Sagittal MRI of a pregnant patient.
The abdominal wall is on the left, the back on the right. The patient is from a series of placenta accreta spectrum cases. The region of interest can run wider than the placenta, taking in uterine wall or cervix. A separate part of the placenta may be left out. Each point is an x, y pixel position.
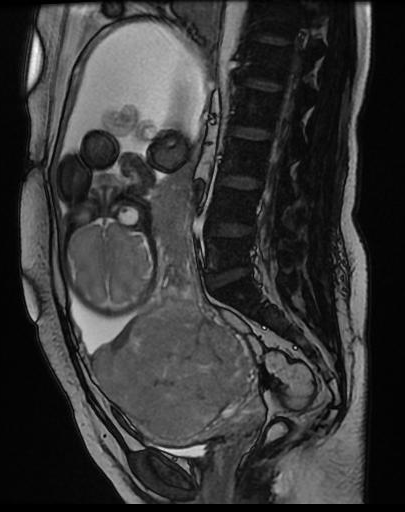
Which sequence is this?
BTFE (balanced gradient echo).
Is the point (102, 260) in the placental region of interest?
No.
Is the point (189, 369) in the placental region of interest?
Yes.